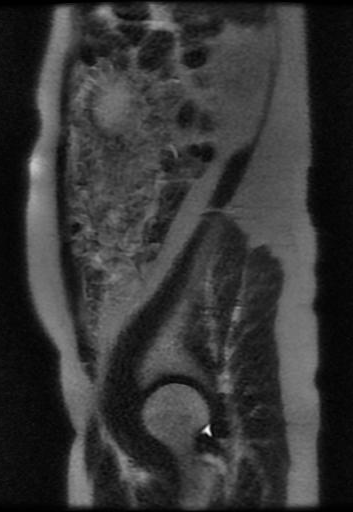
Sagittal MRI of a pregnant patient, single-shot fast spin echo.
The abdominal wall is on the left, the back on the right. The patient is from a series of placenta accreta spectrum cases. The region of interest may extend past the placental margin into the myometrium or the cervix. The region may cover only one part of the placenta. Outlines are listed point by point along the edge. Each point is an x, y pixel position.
The region of interest for placenta accreta is at most about 50% as thick as it is long.
Position of the region of interest for placenta accreta: outline 139,115 158,119 157,193 130,271 98,270 73,239 75,135 125,135.